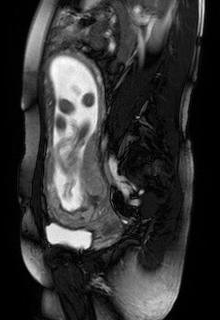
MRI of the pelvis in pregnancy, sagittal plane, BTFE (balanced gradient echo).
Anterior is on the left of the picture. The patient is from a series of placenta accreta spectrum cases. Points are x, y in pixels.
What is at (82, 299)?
Hip or thigh muscle.
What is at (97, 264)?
Pubic bone.
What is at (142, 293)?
Subcutaneous fat.
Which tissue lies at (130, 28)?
Maternal bowel.
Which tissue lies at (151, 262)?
Gluteal muscle.